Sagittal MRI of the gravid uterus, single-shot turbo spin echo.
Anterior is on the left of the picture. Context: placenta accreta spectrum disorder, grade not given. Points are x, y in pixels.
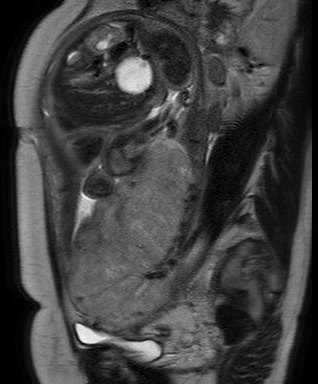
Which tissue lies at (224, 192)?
Iliopsoas muscle.
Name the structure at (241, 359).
Gluteal muscle.
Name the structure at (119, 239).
Placenta.
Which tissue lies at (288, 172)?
Paraspinal muscle.
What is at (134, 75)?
Fetal trunk.